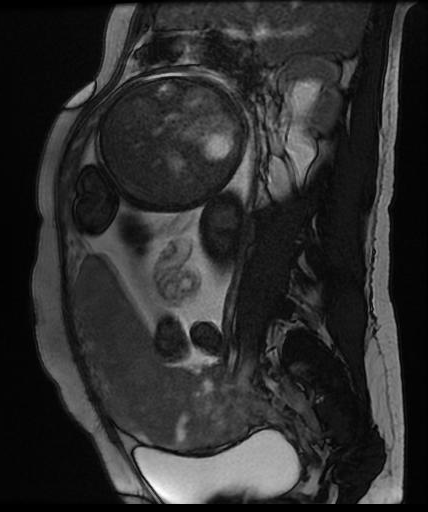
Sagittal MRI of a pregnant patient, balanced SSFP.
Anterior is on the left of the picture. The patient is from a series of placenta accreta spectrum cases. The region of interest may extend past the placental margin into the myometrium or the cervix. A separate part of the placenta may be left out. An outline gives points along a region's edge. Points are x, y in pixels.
Position of the placental region of interest: outline 82,254 102,258 159,359 171,369 195,376 214,370 253,388 274,404 276,418 219,445 184,452 144,446 109,422 72,326 68,287.
Measurements: The region takes up about 8% of the picture's area. It spans about 40% of the picture's height.